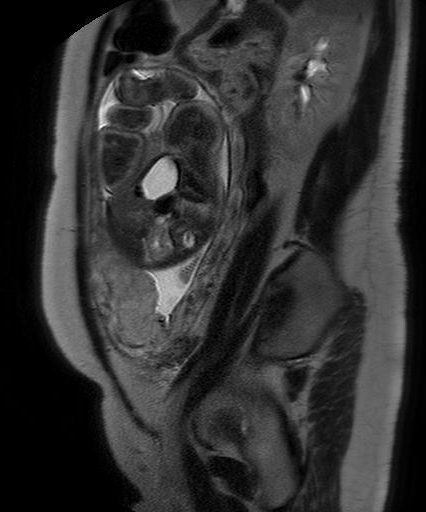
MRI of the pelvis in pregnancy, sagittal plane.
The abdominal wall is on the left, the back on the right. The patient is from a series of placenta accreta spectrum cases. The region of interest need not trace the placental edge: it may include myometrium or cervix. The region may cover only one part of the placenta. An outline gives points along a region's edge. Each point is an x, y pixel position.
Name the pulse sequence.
Single-shot fast spin echo.
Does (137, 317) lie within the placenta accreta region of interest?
Yes, it lies within the region.
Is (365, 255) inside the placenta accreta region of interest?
No, it is outside.
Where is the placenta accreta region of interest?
Placenta accreta region of interest: outline (93, 216) (104, 223) (126, 260) (152, 279) (158, 293) (159, 317) (165, 323) (169, 322) (175, 305) (199, 277) (220, 243) (236, 231) (190, 330) (166, 356) (139, 358) (117, 343) (87, 275).